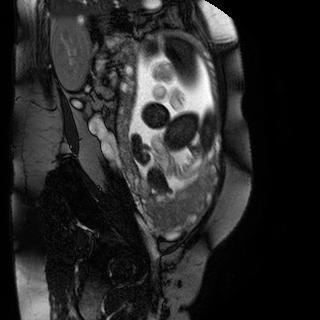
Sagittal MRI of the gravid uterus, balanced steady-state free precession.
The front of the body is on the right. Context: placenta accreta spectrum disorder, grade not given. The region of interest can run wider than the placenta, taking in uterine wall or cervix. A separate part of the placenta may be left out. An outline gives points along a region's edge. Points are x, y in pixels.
Measurements: At its thickest the placental region of interest measures about 40% of its long extent.
Placental region of interest: outline 214,159 192,183 162,202 157,202 148,194 142,180 138,177 135,179 133,200 155,233 176,238 194,227 212,192 216,177.